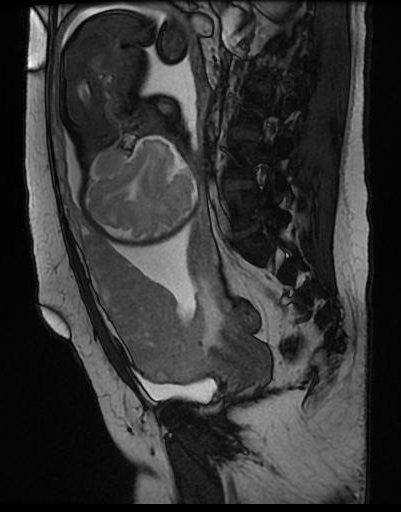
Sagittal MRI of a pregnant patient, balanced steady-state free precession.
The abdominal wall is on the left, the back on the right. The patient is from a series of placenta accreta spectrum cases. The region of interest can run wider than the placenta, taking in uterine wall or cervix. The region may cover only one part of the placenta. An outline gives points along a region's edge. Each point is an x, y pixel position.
Placenta accreta region of interest: outline 203,208 208,210 226,295 245,331 263,343 268,354 268,373 244,385 226,384 212,376 185,384 158,383 138,372 99,304 84,253 84,242 93,230 163,288 172,298 179,322 189,326 199,300 190,269 191,232.
The region takes up about 8% of the picture's area. From top to bottom the region covers roughly 35% of the picture.